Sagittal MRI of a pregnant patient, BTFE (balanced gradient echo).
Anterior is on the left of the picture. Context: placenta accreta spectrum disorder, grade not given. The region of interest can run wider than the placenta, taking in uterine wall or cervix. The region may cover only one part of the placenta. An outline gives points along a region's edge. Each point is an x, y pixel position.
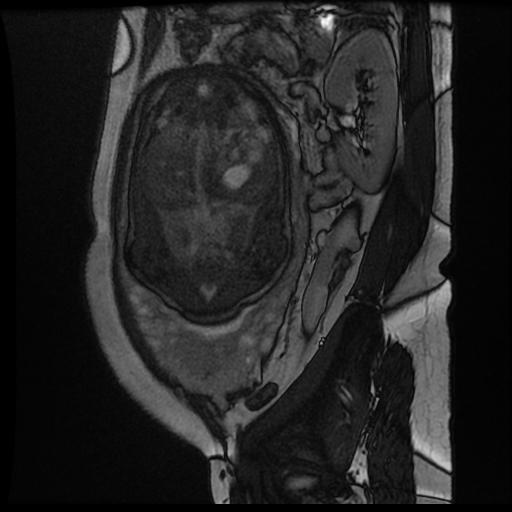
The placenta accreta region of interest fills about 2% of the picture. From top to bottom the region covers roughly 15% of the picture.
Placenta accreta region of interest: outline (256, 319) (262, 328) (255, 345) (257, 372) (246, 393) (232, 398) (179, 385) (163, 369) (140, 325) (166, 323) (196, 337) (220, 337).